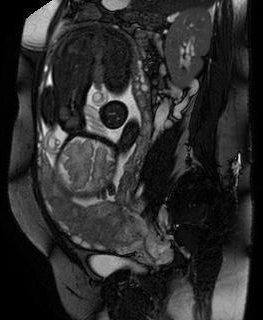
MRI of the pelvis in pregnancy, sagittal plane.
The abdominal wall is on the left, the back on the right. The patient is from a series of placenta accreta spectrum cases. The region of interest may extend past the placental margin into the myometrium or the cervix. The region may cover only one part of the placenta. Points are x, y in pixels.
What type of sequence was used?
BTFE (balanced gradient echo).
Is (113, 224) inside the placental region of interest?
Yes.
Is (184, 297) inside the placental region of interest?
No, it is outside.
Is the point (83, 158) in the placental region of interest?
No, it lies outside the region.